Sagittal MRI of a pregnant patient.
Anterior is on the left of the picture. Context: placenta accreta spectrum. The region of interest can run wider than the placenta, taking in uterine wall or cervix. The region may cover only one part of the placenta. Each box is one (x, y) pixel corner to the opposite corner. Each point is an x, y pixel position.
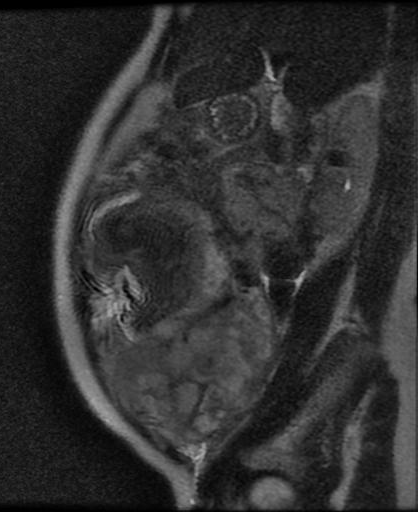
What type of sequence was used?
Single-shot turbo spin echo (ssh-TSE).
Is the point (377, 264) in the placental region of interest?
No, it lies outside the region.
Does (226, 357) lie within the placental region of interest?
Yes, it is inside.
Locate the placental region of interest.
Placental region of interest: box (98, 295) to (275, 443).